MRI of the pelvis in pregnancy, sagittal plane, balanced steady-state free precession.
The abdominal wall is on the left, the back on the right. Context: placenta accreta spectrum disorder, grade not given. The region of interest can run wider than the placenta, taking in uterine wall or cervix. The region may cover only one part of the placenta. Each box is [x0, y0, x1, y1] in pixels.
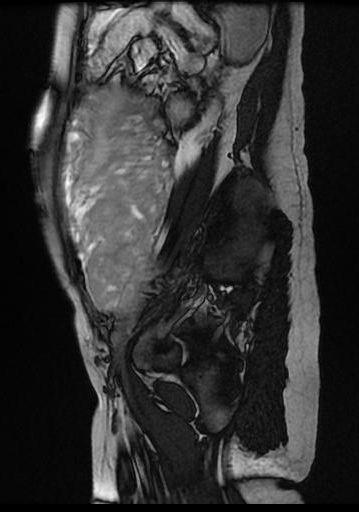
- The placenta accreta region of interest is at most about 50% as thick as it is long.
- It spans about 45% of the picture's height.
Placenta accreta region of interest: box [63, 89, 171, 312].